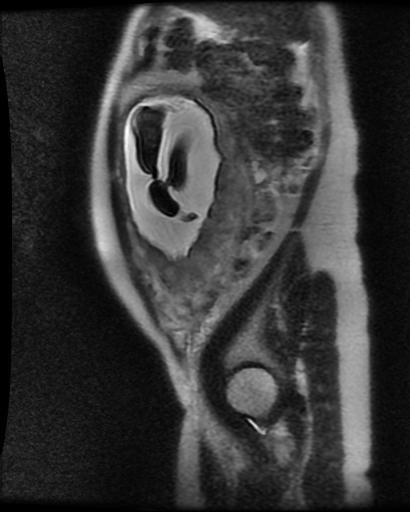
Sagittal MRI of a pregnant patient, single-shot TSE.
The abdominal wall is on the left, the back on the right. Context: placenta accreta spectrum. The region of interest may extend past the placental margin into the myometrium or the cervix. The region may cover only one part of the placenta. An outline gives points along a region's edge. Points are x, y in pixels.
The placenta accreta region of interest spans about 45% of the picture's height. It fills about 5% of the picture.
{"placenta accreta region of interest": "outline (202, 96) (222, 105) (239, 133) (254, 177) (250, 225) (218, 300) (187, 323) (167, 324) (133, 266) (127, 220) (142, 244) (159, 250) (167, 263) (194, 249) (216, 199) (223, 161) (213, 117) (195, 100)"}